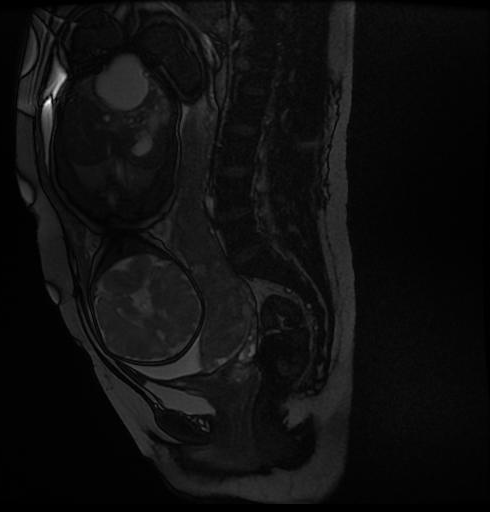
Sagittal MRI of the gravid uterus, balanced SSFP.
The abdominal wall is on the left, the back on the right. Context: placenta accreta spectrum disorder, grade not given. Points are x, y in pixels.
{"maternal vertebral body": "(264, 53)", "fetal trunk": "(82, 116)", "placenta": "(188, 205)", "fetal brain": "(123, 331)"}